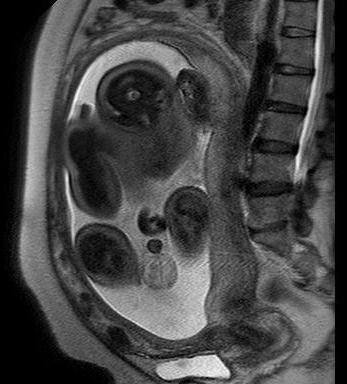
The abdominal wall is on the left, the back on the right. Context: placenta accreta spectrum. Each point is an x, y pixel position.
Sagittal MRI of the gravid uterus, single-shot TSE.
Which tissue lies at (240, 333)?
Cervix.
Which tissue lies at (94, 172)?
Fetal limb.
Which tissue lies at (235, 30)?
Maternal bowel.
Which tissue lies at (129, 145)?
Fetal face or neck.
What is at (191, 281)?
Amniotic fluid.